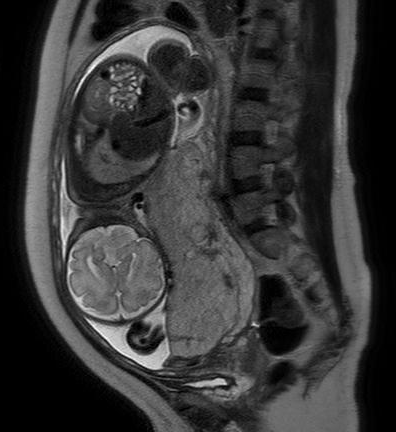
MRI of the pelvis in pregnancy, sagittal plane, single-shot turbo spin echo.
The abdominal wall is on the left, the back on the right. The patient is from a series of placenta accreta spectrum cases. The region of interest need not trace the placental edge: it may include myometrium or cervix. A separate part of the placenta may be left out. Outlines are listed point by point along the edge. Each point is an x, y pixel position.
The placenta accreta region of interest takes up about 9% of the picture's area. It is at most about 35% as thick as it is long.
Position of the placenta accreta region of interest: outline 211,131 217,162 215,206 254,276 248,319 209,365 170,370 164,367 172,352 166,327 170,258 145,209 147,184 182,143.